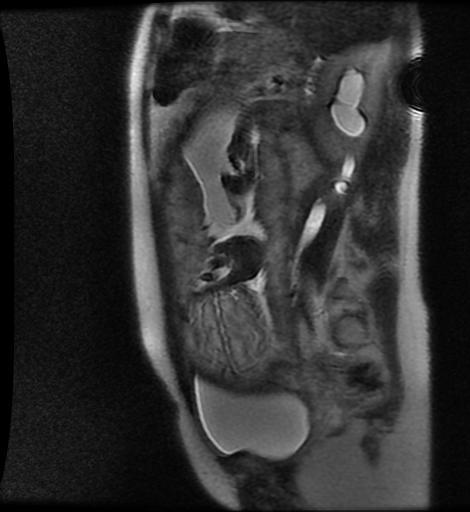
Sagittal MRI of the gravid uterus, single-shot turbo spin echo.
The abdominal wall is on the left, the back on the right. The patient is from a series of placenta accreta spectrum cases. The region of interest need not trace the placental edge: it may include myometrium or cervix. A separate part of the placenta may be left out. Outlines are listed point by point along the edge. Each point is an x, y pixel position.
The region of interest for placenta accreta takes up about 2% of the picture's area. From top to bottom the region covers roughly 45% of the picture.
Region of interest for placenta accreta: outline 266,134 277,138 287,187 285,289 288,324 296,349 294,363 283,361 281,341 266,298 266,252 270,235 259,208 262,145.